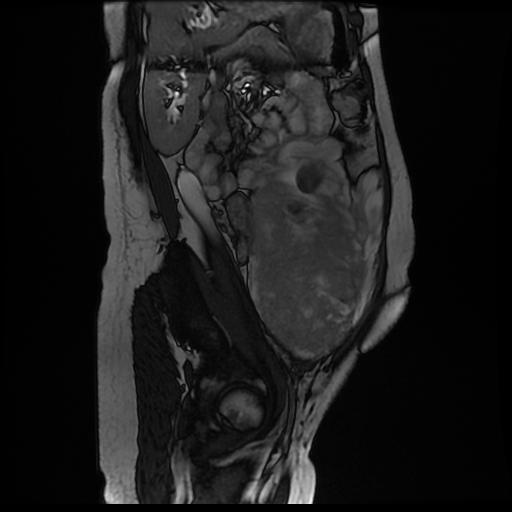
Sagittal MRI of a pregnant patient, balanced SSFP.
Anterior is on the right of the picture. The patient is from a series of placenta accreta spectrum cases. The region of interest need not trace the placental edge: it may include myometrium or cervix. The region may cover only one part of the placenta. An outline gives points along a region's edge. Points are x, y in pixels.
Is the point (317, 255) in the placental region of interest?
Yes, it lies within the region.
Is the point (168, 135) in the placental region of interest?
No.
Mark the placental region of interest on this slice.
Placental region of interest: outline 283,182 252,196 256,292 278,334 306,349 323,348 341,330 351,305 355,246 336,213 302,203.